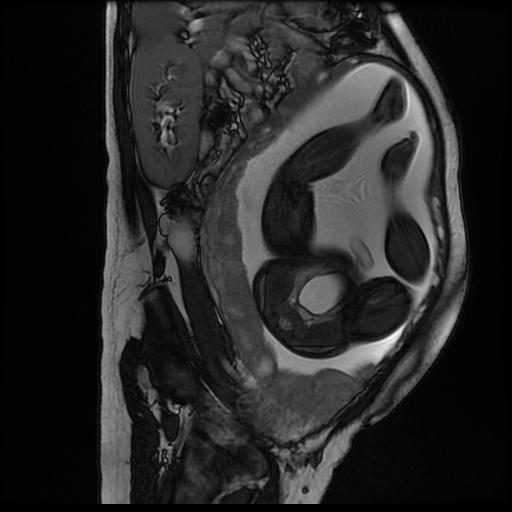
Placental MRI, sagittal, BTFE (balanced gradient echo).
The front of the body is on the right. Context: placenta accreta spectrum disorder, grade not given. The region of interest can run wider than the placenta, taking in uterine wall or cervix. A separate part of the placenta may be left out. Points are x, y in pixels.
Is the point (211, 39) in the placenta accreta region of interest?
No.
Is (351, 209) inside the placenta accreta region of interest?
No, it lies outside the region.